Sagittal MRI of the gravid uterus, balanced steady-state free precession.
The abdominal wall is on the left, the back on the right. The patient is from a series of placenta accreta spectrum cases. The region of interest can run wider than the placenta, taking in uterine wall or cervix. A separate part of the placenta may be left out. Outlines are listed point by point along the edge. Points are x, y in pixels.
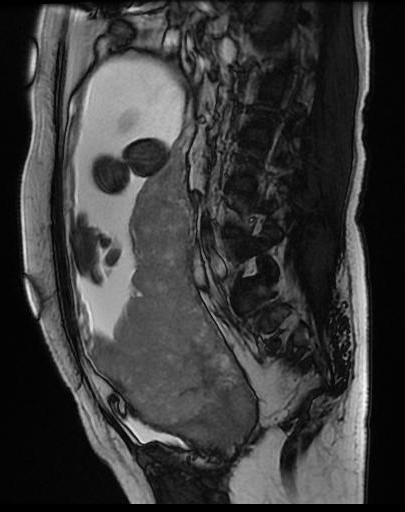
At its thickest the placental region of interest measures about 40% of its long extent. It takes up about 12% of the picture's area.
Position of the placental region of interest: outline (180, 146) (191, 197) (192, 275) (256, 405) (258, 421) (224, 448) (202, 447) (153, 427) (92, 366) (91, 338) (114, 341) (115, 324) (132, 294) (138, 255) (131, 214) (149, 176).